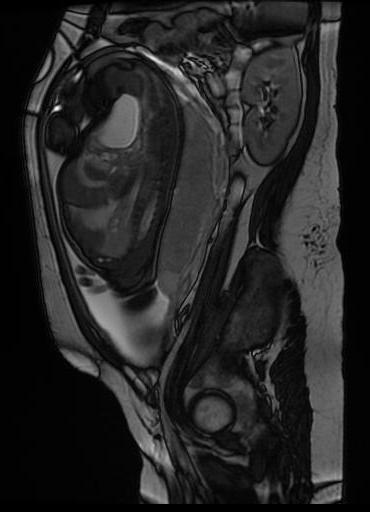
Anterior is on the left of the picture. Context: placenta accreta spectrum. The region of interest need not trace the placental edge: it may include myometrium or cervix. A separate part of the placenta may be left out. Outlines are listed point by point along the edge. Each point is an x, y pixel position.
Placental MRI, sagittal.
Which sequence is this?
BTFE (balanced gradient echo).
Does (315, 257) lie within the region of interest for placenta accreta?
No, it is outside.
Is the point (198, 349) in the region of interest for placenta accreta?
No.
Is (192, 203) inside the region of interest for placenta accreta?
Yes.
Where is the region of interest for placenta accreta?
Region of interest for placenta accreta: outline 186,89 198,92 217,120 228,163 204,261 176,311 158,288 156,265 182,158.